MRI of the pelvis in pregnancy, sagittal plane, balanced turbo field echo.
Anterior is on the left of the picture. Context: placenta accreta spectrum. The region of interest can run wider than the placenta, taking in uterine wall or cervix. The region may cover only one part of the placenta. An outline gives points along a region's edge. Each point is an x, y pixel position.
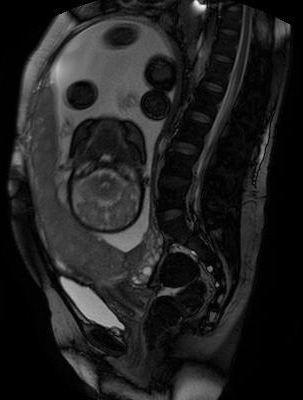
Position of the placenta accreta region of interest: outline (44, 72) (54, 99) (55, 188) (66, 211) (83, 231) (126, 255) (139, 248) (154, 226) (163, 234) (162, 252) (148, 285) (152, 295) (135, 316) (120, 313) (87, 282) (57, 271) (40, 238) (26, 150) (31, 97).
- The region is at most about 20% as thick as it is long.
- It fills about 9% of the picture.